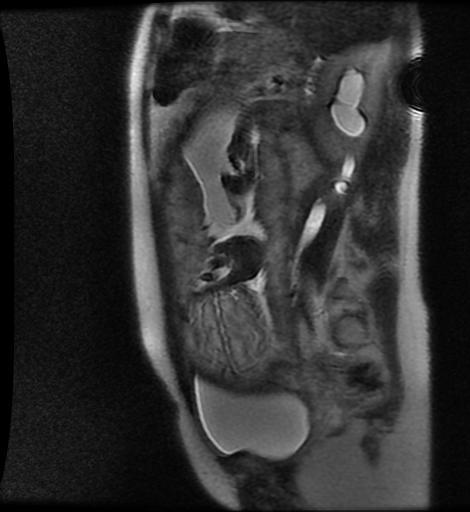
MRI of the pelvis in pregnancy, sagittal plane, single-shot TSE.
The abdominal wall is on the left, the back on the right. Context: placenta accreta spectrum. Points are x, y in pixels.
Position of the placenta: (273, 165).
Position of the maternal bladder: (239, 425).
Position of the subcutaneous fat: (402, 450).
Position of the gluteal muscle: (337, 464).